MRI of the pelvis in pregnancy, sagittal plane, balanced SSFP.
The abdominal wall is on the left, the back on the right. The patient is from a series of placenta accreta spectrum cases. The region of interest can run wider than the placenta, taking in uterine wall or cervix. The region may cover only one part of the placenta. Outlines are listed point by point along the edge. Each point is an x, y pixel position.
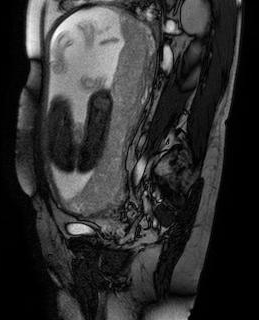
The placental region of interest takes up about 9% of the picture's area.
Placental region of interest: outline (132, 14) (149, 25) (156, 67) (149, 99) (128, 148) (124, 168) (127, 194) (119, 210) (122, 222) (111, 229) (79, 219) (64, 208) (86, 190) (108, 146) (115, 73) (125, 42) (125, 17).